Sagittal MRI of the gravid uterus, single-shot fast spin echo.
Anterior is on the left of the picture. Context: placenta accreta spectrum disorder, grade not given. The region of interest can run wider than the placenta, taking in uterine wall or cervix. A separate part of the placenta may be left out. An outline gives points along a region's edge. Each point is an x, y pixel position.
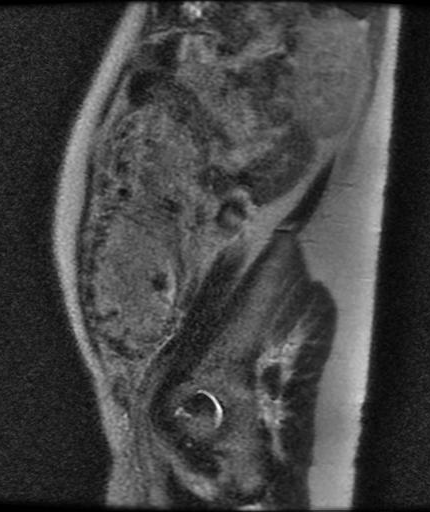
- The placental region of interest fills about 11% of the picture.
- At its thickest the region measures about 45% of its long extent.
Position of the placental region of interest: outline 162,104 195,116 212,156 206,239 185,306 162,339 132,358 115,352 96,323 83,227 110,139 126,112.